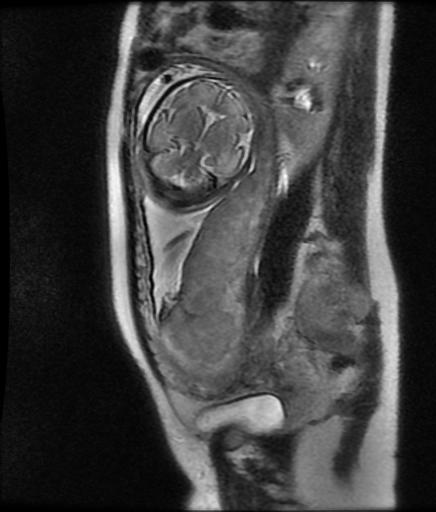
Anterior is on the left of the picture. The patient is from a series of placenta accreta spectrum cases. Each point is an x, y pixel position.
Sagittal MRI of a pregnant patient, single-shot turbo spin echo (ssh-TSE).
{"paraspinal muscle": "(354, 42)", "maternal bowel": "(241, 50)", "placenta": "(233, 239)", "iliopsoas muscle": "(275, 273)"}